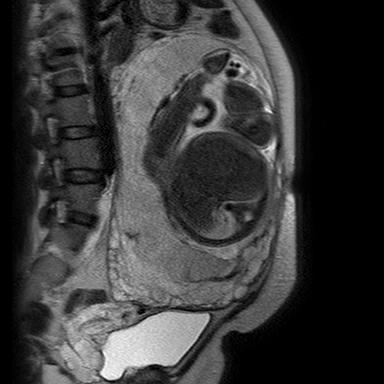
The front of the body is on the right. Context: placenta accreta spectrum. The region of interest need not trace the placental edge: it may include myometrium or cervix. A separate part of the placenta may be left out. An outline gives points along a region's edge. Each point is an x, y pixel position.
Sagittal MRI of a pregnant patient.
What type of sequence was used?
Single-shot TSE.
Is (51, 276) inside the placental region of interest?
No.
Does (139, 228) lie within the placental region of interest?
Yes, it lies within the region.
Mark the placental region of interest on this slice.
Placental region of interest: outline (197, 32) (147, 47) (115, 84) (118, 177) (108, 279) (116, 300) (207, 311) (234, 300) (232, 264) (196, 251) (169, 229) (158, 193) (141, 166) (153, 114) (169, 90) (196, 69) (208, 50) (234, 44).